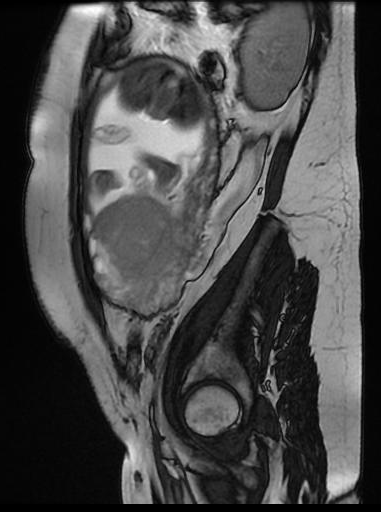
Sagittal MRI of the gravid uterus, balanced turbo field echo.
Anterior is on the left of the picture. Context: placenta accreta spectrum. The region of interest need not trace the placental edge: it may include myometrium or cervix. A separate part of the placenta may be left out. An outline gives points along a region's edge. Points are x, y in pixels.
Position of the region of interest for placenta accreta: outline 218,155 191,264 170,307 146,315 110,299 90,269 85,205 93,212 126,195 167,202.
Measurements: The region takes up about 6% of the picture's area.